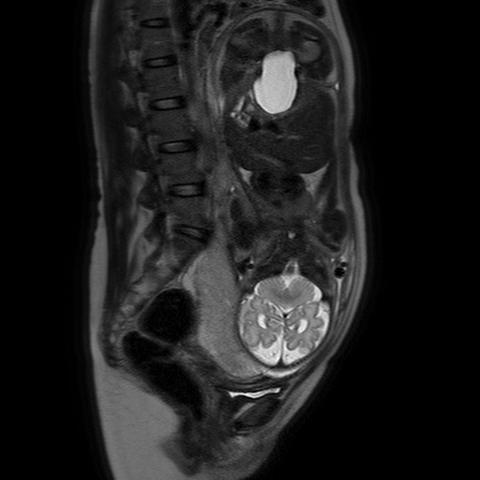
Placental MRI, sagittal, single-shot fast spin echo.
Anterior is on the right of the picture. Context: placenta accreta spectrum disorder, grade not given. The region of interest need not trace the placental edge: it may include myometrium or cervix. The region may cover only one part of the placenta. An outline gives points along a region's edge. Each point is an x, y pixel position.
Position of the region of interest for placenta accreta: outline (224, 162) (215, 171) (213, 231) (207, 247) (186, 269) (184, 285) (195, 298) (196, 331) (189, 350) (195, 366) (214, 383) (240, 384) (261, 381) (235, 341) (235, 288) (226, 241).
From top to bottom the region covers roughly 45% of the picture. At its thickest the region measures about 20% of its long extent.